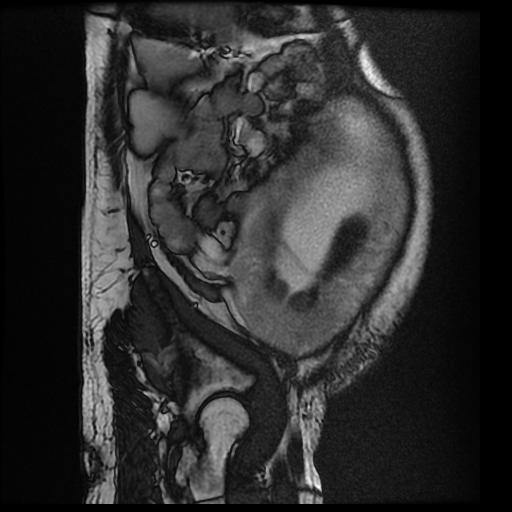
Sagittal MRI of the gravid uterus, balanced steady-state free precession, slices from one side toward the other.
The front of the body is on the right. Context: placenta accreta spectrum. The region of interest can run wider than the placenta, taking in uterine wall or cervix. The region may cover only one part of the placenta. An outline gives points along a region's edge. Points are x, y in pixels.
Image 1: placenta accreta region of interest, outline (255, 205) (235, 241) (233, 291) (244, 323) (272, 344) (307, 354) (343, 328) (364, 297) (366, 270) (357, 261) (306, 311) (290, 311) (258, 276).
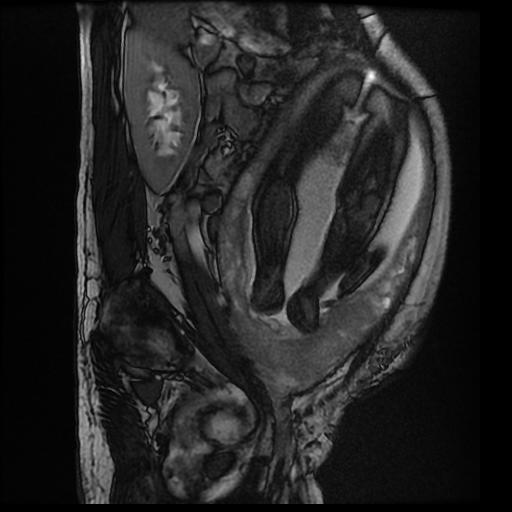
Image 2: region of interest, outline (366, 291) (355, 292) (329, 307) (324, 324) (315, 332) (291, 338) (277, 338) (253, 325) (242, 300) (222, 294) (218, 299) (258, 374) (272, 388) (300, 392) (331, 375) (374, 324) (379, 302) (377, 294).
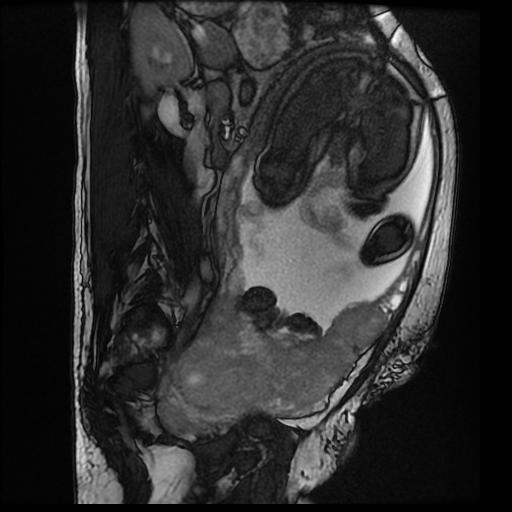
Image 3: region of interest, outline (222, 261) (210, 306) (163, 377) (159, 417) (193, 437) (234, 424) (251, 406) (290, 418) (319, 412) (387, 324) (382, 307) (365, 301) (347, 306) (317, 339) (267, 340) (236, 309) (241, 285).
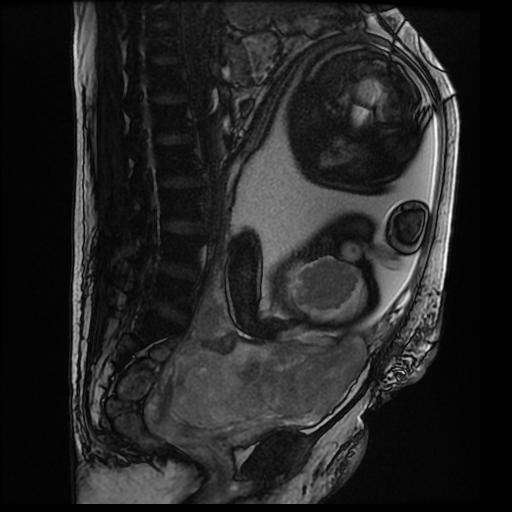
Image 4: region of interest, outline (210, 290) (147, 404) (149, 420) (166, 436) (238, 446) (280, 427) (315, 424) (341, 400) (376, 340) (370, 330) (256, 342) (237, 335).
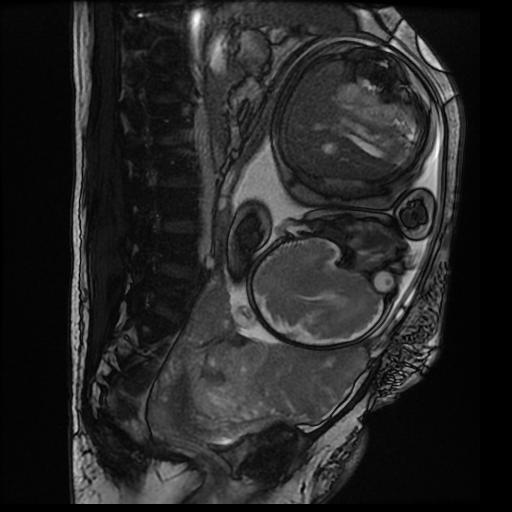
Image 5: region of interest, outline (212, 273) (203, 274) (152, 386) (149, 424) (155, 435) (227, 442) (267, 423) (326, 418) (351, 392) (365, 352) (302, 352) (245, 341) (235, 329) (228, 289).
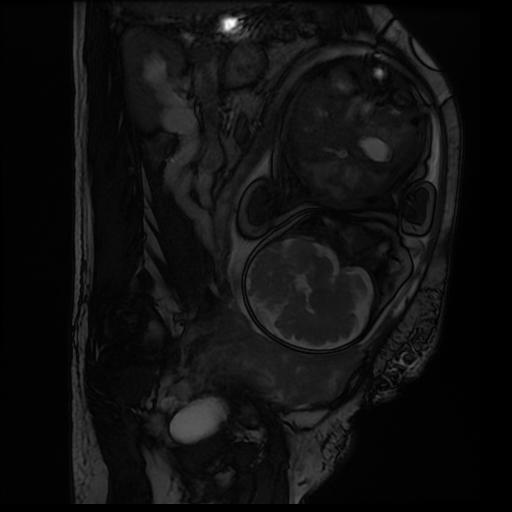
Image 6: region of interest, outline (235, 321) (234, 349) (261, 392) (283, 410) (332, 405) (346, 391) (367, 346) (328, 353) (284, 350).